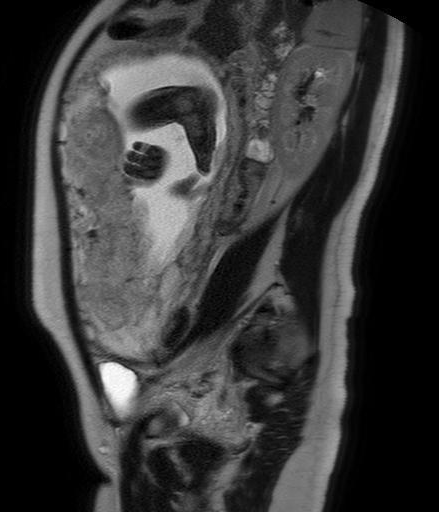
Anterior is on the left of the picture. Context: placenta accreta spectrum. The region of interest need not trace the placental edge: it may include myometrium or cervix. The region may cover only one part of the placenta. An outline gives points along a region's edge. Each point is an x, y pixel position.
Sagittal MRI of the gravid uterus, single-shot turbo spin echo.
{"placental region of interest": "outline 94,85 122,140 114,166 127,187 129,203 140,201 145,207 141,234 147,239 143,285 148,292 157,288 162,271 194,239 227,165 211,249 191,297 161,326 160,343 165,350 161,363 113,356 94,345 78,324 57,134 64,111"}
The region spans about 55% of the picture's height.